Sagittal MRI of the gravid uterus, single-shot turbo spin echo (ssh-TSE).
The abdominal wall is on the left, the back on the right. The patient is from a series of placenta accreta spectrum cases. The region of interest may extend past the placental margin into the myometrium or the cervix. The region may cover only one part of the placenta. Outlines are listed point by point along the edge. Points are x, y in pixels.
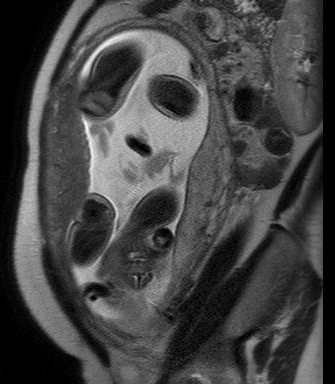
Measurements: The placenta accreta region of interest fills about 4% of the picture. From top to bottom the region covers roughly 50% of the picture.
Position of the placenta accreta region of interest: outline 211,105 226,120 234,179 213,237 194,270 173,293 177,279 177,224 185,207 190,183 188,172 206,135.